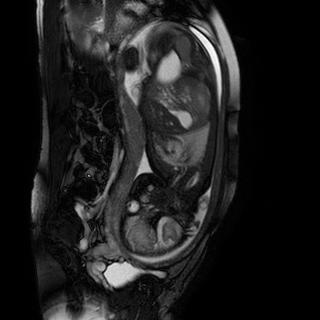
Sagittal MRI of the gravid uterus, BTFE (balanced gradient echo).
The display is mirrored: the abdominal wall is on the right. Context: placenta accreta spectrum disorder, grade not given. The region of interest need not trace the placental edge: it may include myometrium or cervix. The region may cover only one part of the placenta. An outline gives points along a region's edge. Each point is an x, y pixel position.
Position of the region of interest for placenta accreta: outline (118, 91) (125, 146) (124, 158) (114, 180) (107, 204) (107, 239) (110, 247) (121, 256) (126, 257) (117, 238) (117, 221) (141, 152) (143, 126) (131, 102) (123, 93).
The region fills about 2% of the picture.